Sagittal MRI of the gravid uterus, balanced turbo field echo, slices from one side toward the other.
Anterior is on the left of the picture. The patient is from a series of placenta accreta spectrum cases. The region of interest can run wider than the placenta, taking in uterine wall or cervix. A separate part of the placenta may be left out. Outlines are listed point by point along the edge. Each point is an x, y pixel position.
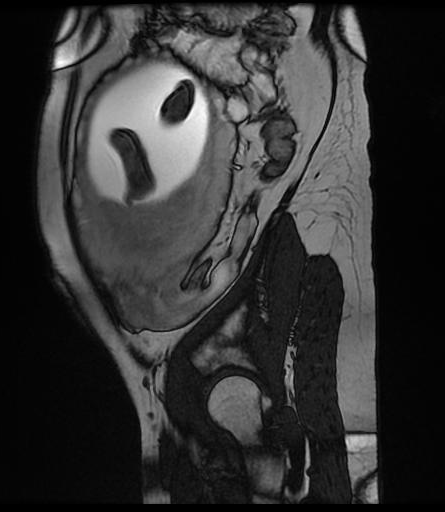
Image 1: placental region of interest, outline 195,176 215,213 214,234 167,295 147,297 97,270 74,221 76,182 126,204 165,198.
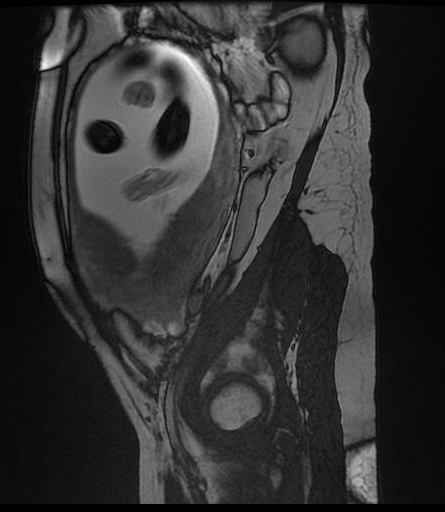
Image 2: region of interest, outline 225,106 239,137 239,183 232,209 189,289 184,326 161,334 142,330 120,310 104,310 83,277 72,246 78,213 82,206 103,219 122,235 136,258 147,262 204,181 215,155.
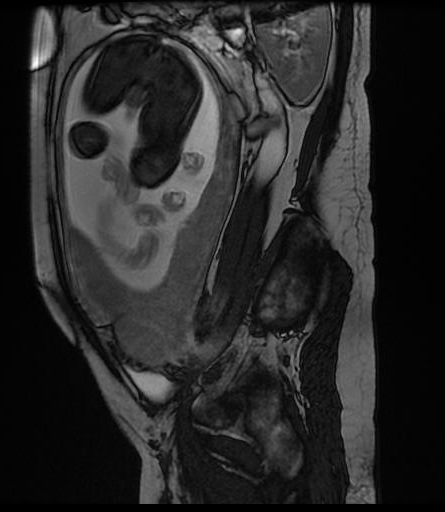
Image 3: region of interest, outline 226,102 239,132 236,186 194,322 195,365 178,375 140,371 123,356 113,325 96,322 78,300 68,275 65,222 90,240 104,266 128,288 157,291 216,163.
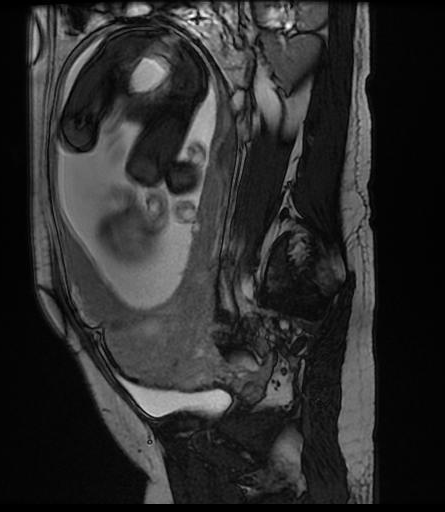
Image 4: region of interest, outline 216,155 225,174 226,198 217,252 214,340 223,356 256,362 262,370 263,391 253,401 225,387 183,393 133,380 109,354 100,324 87,321 76,309 64,269 56,210 83,255 128,306 166,307 187,276 197,200 204,173.
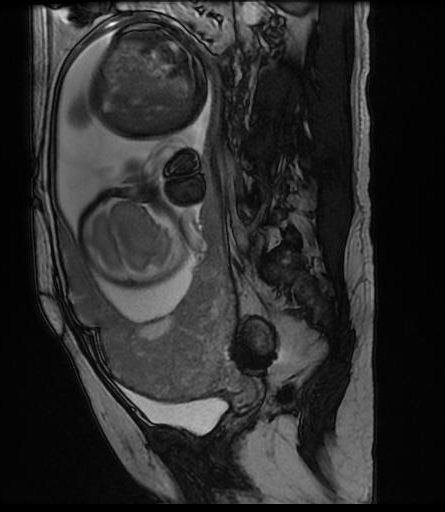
Image 5: region of interest, outline 208,170 219,200 225,260 236,304 234,330 227,342 237,369 260,378 261,400 242,413 227,399 214,395 184,404 162,402 109,375 101,358 97,329 86,326 73,312 57,243 55,205 111,307 140,322 168,317 181,300 195,264 206,256 208,238 202,213.
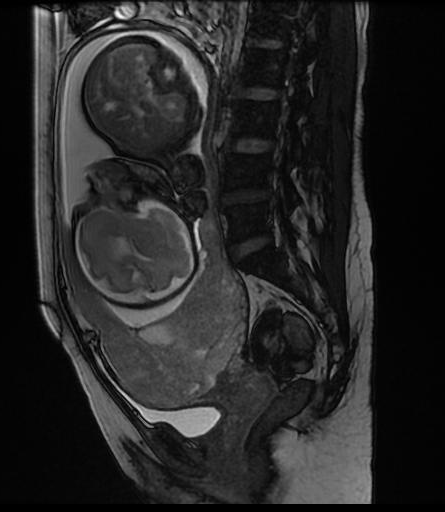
Image 6: region of interest, outline 216,211 247,298 250,359 270,378 272,396 248,412 228,414 207,406 140,406 104,367 97,329 74,308 61,225 70,227 94,295 130,327 147,327 166,320 194,288 201,225.
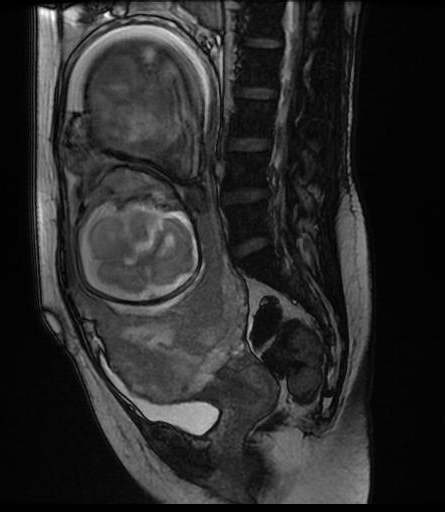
Image 7: region of interest, outline 217,205 230,261 244,283 247,344 280,391 249,413 132,396 110,370 96,322 80,313 72,290 70,260 84,295 102,303 112,318 155,317 178,304 204,274 201,215.
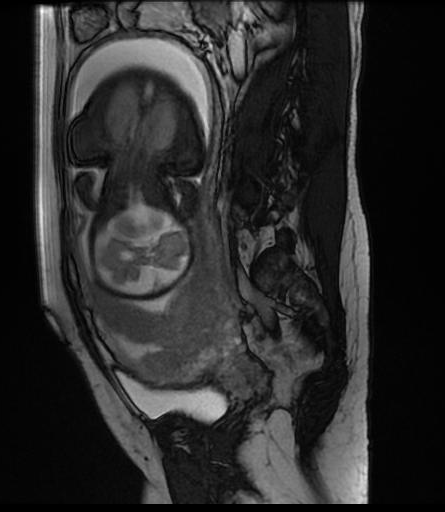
Image 8: region of interest, outline 212,183 212,206 241,296 248,346 268,378 265,387 250,395 229,397 208,383 185,391 155,390 139,384 123,373 95,331 80,285 77,238 93,284 105,299 146,312 167,312 191,278 195,260 192,228 204,189.
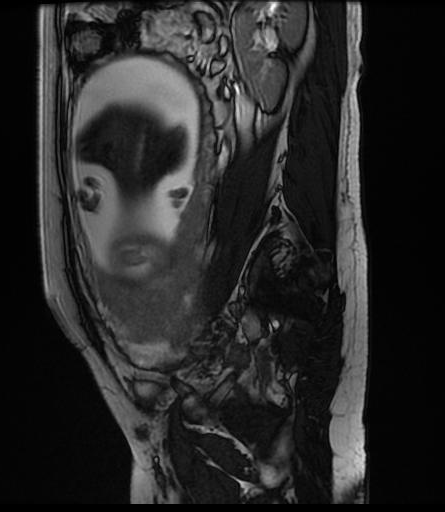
Image 9: region of interest, outline 206,184 209,201 198,280 202,313 186,335 187,354 163,366 136,365 103,322 88,268 122,279 150,276 171,250 194,194.
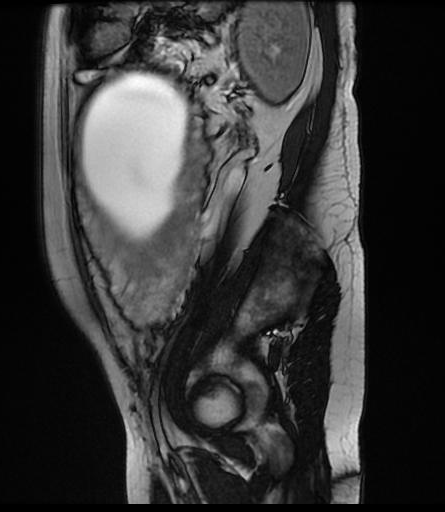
Image 10: region of interest, outline 202,139 208,147 197,237 179,309 144,326 132,323 115,303 83,229 77,169 113,227 128,240 148,240 168,214 186,154.